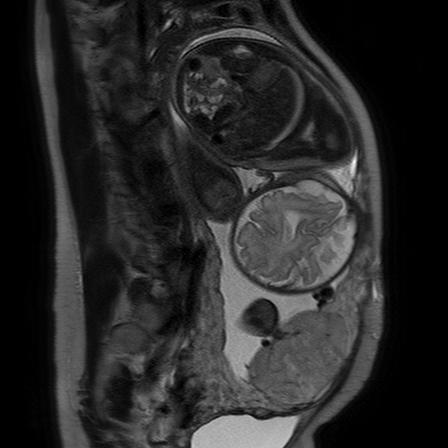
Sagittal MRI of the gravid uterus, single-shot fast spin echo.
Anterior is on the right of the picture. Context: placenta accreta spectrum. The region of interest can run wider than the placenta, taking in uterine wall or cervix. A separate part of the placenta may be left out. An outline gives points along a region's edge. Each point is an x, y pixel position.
Position of the placenta accreta region of interest: outline 320,311 288,320 253,359 252,387 270,402 292,409 315,403 355,351 355,318.
The region spans about 20% of the picture's height.